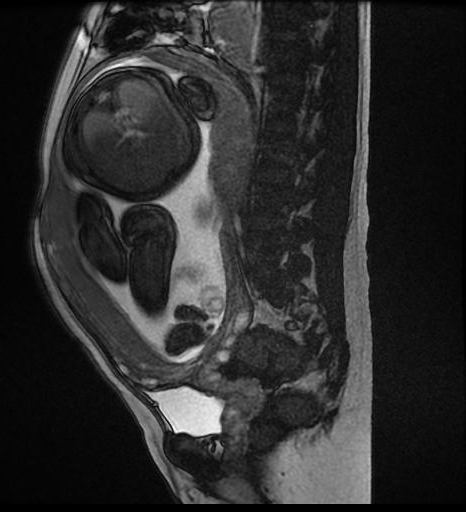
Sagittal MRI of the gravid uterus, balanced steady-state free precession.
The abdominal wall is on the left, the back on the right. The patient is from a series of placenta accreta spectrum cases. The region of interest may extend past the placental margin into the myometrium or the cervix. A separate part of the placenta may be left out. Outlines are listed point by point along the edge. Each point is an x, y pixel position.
{"placental region of interest": "outline 169,48 189,51 229,66 240,80 253,112 252,164 231,230 249,315 243,331 222,359 219,382 210,392 201,392 191,385 135,383 126,377 65,301 47,263 41,238 54,153 69,198 70,243 84,269 152,354 178,364 199,359 205,352 223,318 227,297 220,253 223,223 208,177 215,126 206,82 198,74 146,52"}
The region fills about 8% of the picture. From top to bottom the region covers roughly 65% of the picture.